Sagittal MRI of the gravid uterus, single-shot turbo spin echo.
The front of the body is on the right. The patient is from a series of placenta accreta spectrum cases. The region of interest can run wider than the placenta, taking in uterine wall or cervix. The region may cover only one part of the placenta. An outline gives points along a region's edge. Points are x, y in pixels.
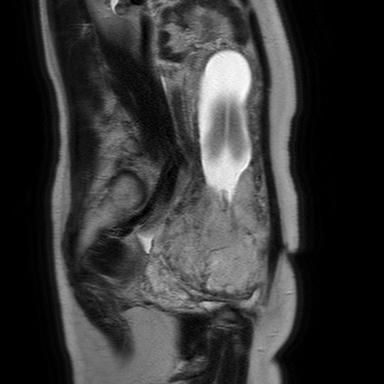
- At its thickest the region of interest for placenta accreta measures about 60% of its long extent.
- It spans about 35% of the picture's height.
Position of the region of interest for placenta accreta: outline (259, 158) (240, 179) (230, 207) (226, 190) (209, 189) (197, 167) (156, 233) (153, 251) (159, 263) (191, 300) (241, 299) (265, 279) (269, 210).